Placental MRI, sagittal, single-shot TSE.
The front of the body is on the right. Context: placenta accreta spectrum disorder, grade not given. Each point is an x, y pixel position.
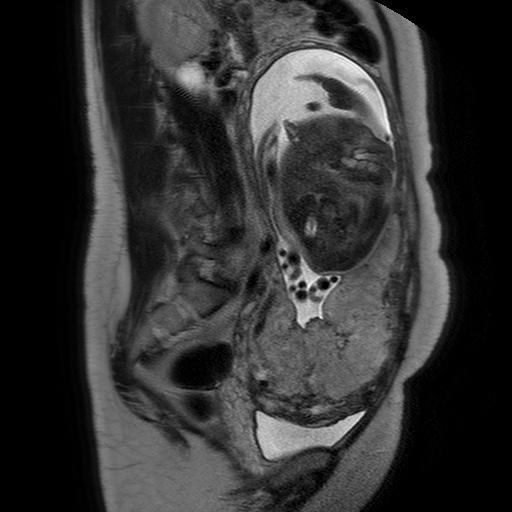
Amniotic fluid: (282, 95).
Iliopsoas muscle: (201, 132).
Fetal trunk: (311, 138).
Paraspinal muscle: (145, 156).
Fetal limb: (385, 160).
Subcutaneous fat: (113, 281) and (143, 464).
Myometrium: (264, 300).
Maternal bladder: (275, 439).